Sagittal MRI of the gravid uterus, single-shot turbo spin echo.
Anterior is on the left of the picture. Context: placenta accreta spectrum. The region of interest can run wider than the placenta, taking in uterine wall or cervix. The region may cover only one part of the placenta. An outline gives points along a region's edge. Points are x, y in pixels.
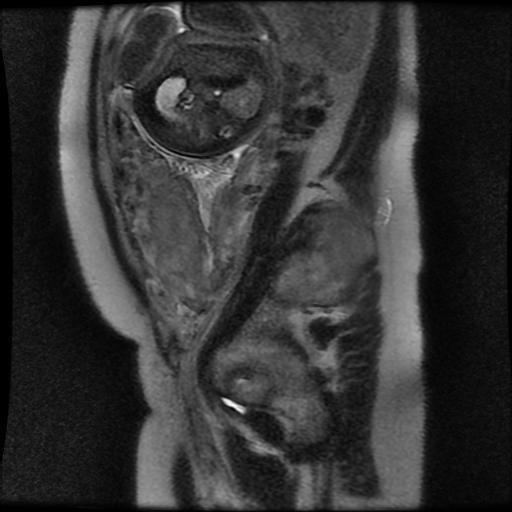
Position of the placenta accreta region of interest: outline 276,130 272,166 228,300 198,308 171,293 142,259 139,225 145,189 160,172 182,179 197,203 200,235 211,268 211,211 253,144.
From top to bottom the region covers roughly 35% of the picture. It is at most about 30% as thick as it is long.